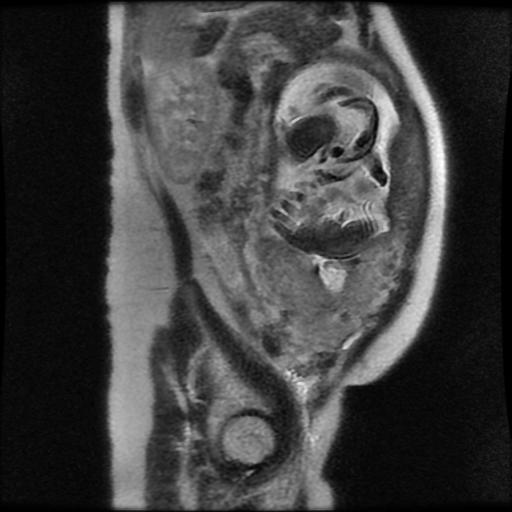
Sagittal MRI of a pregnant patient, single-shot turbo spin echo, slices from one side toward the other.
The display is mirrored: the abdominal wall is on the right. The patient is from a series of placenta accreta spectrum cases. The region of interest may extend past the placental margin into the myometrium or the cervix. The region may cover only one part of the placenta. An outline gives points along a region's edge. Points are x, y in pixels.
Image 1: placenta accreta region of interest, outline (392, 230) (369, 244) (335, 298) (318, 288) (302, 255) (286, 241) (257, 237) (245, 246) (244, 272) (301, 372) (342, 358) (386, 311) (402, 265).
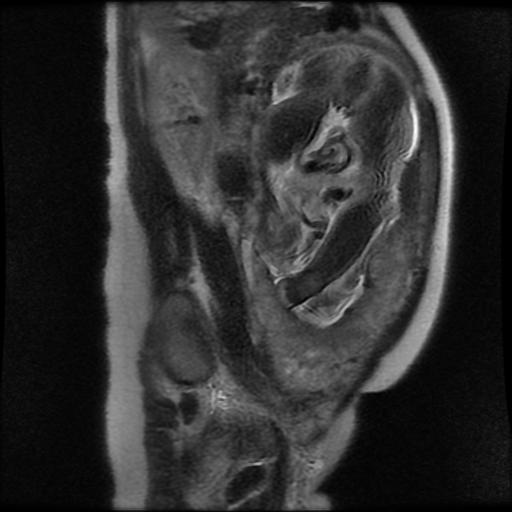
Image 2: region of interest, outline (401, 218) (381, 247) (362, 296) (333, 326) (310, 331) (290, 320) (246, 236) (240, 239) (246, 302) (265, 378) (285, 402) (301, 404) (329, 394) (353, 379) (372, 358) (418, 267) (410, 232).
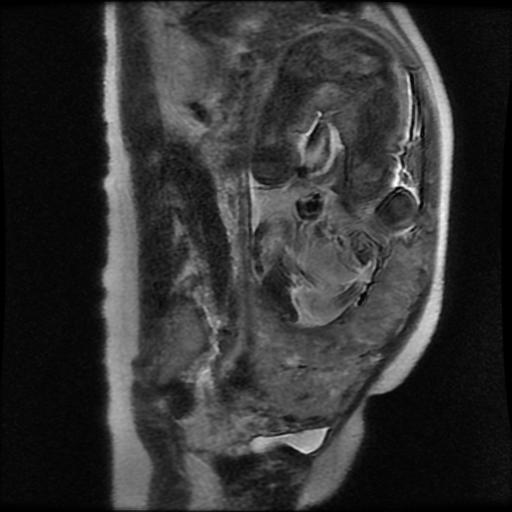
Image 3: region of interest, outline (419, 226) (410, 245) (395, 244) (363, 300) (324, 326) (299, 329) (275, 315) (252, 280) (246, 377) (258, 407) (278, 418) (321, 417) (354, 393) (407, 331) (425, 287) (433, 244).
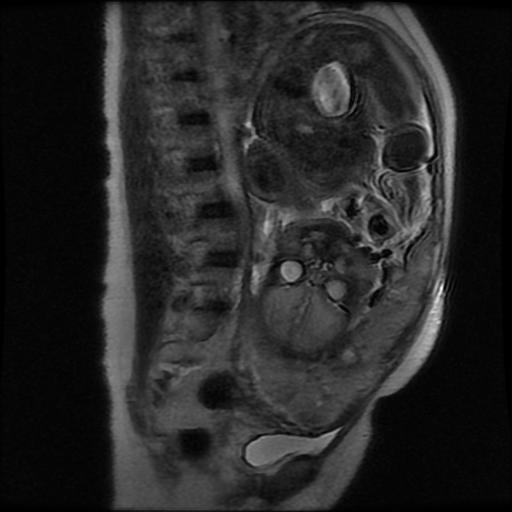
Image 4: region of interest, outline (433, 220) (409, 251) (407, 266) (391, 266) (377, 310) (355, 328) (358, 359) (352, 364) (300, 364) (277, 355) (256, 318) (257, 294) (244, 298) (232, 360) (239, 388) (257, 415) (308, 435) (344, 420) (390, 366) (433, 289) (441, 249).
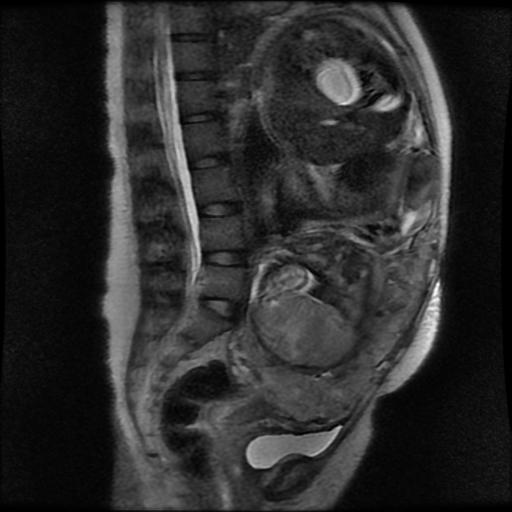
Image 5: region of interest, outline (435, 201) (430, 221) (391, 257) (385, 292) (362, 345) (326, 378) (290, 374) (262, 359) (240, 319) (228, 354) (240, 395) (206, 406) (210, 436) (229, 441) (260, 430) (317, 430) (348, 416) (400, 349) (434, 280) (442, 225).
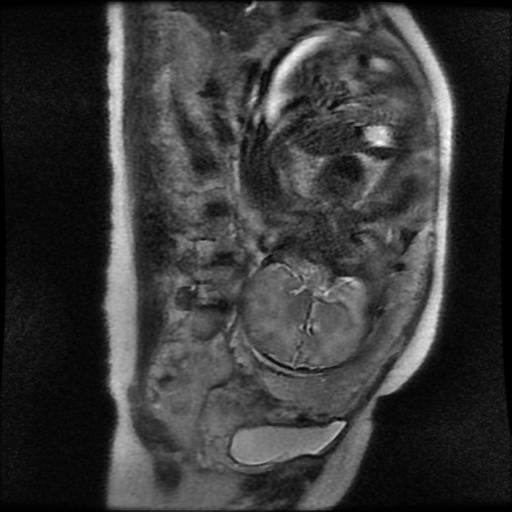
Image 6: region of interest, outline (430, 226) (403, 258) (385, 322) (375, 338) (348, 368) (330, 378) (300, 380) (257, 364) (237, 321) (229, 336) (230, 374) (203, 407) (197, 421) (199, 432) (216, 435) (238, 426) (325, 422) (350, 414) (378, 385) (424, 295).
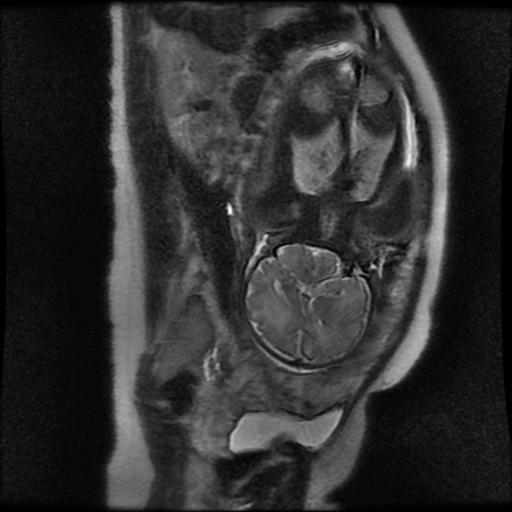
Image 7: region of interest, outline (416, 241) (393, 279) (359, 357) (313, 374) (289, 374) (270, 366) (234, 324) (230, 345) (233, 362) (226, 375) (211, 386) (209, 407) (218, 414) (289, 411) (312, 416) (339, 402) (403, 332) (418, 256).